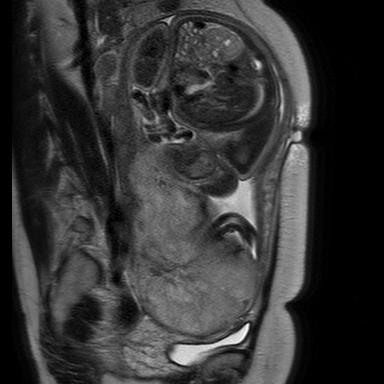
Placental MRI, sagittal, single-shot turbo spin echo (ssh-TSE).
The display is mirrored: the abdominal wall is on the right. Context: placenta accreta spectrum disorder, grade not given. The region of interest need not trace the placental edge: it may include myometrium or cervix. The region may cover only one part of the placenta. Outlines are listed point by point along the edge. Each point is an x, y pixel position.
At its thickest the region of interest for placenta accreta measures about 50% of its long extent. It takes up about 11% of the picture's area.
{"region of interest for placenta accreta": "outline 137,141 118,144 116,155 129,208 129,269 146,321 174,337 215,337 254,303 257,271 252,256 204,234 193,187 169,179 149,147"}